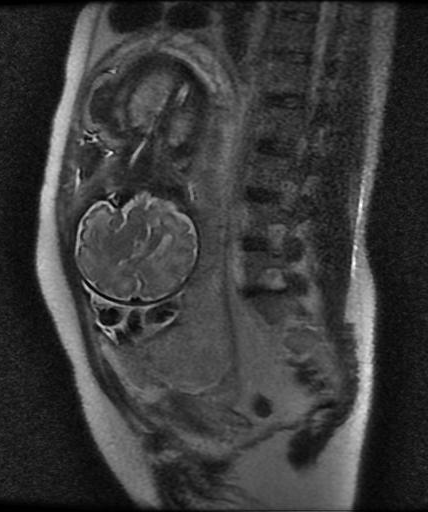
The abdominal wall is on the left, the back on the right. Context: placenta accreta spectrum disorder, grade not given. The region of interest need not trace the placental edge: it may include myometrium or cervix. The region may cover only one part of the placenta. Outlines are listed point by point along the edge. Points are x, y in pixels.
Placental MRI, sagittal, two sequences at about the same level.
Image 1, single-shot TSE: placenta accreta region of interest, outline 219,171 228,175 223,310 232,364 226,395 215,400 230,410 236,428 196,438 128,401 107,365 97,325 128,353 170,325 199,263 197,190.
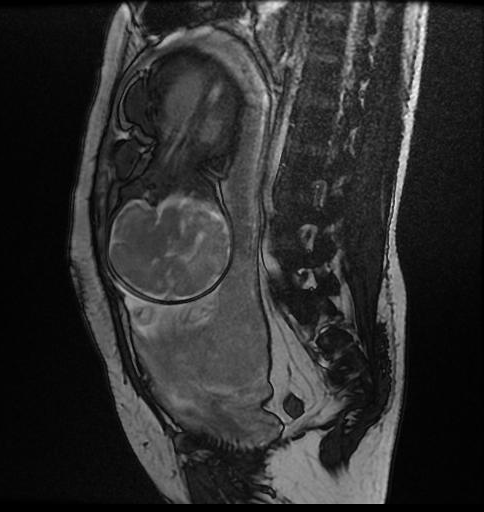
Image 2, balanced turbo field echo: region of interest, outline 261,108 265,159 255,190 256,258 272,363 272,393 261,405 281,425 267,449 225,443 178,424 137,370 129,339 131,326 153,340 173,329 194,335 199,320 216,314 235,253 227,196 248,126.